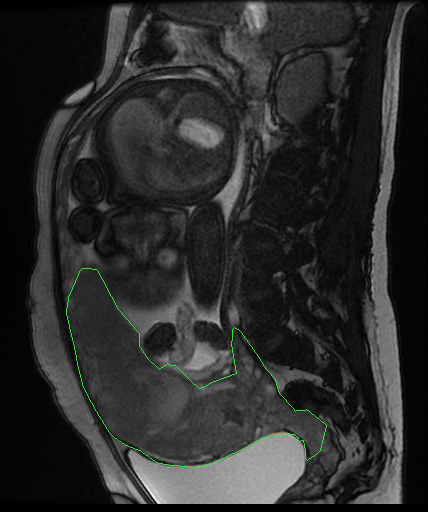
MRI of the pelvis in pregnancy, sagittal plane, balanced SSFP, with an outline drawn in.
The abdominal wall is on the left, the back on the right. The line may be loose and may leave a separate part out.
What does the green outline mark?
The region of interest for placenta accreta. It takes up about 10% of the picture's area. It spans about 40% of the picture's height.